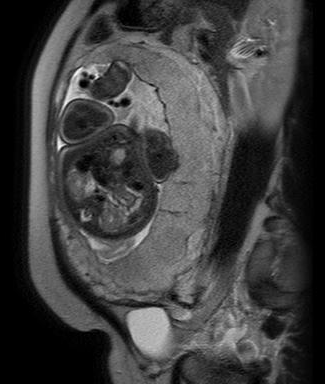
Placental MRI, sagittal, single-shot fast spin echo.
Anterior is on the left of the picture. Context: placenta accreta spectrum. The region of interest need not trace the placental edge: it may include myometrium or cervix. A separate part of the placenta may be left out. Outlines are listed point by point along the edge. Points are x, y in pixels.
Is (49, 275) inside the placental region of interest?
No, it is outside.
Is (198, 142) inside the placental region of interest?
Yes, it is inside.
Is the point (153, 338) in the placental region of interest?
No, it lies outside the region.
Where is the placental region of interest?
Placental region of interest: outline 128,36 159,42 190,59 209,79 225,113 225,161 202,263 188,293 154,306 104,299 90,288 139,248 179,161 162,94 130,64 84,58 89,50.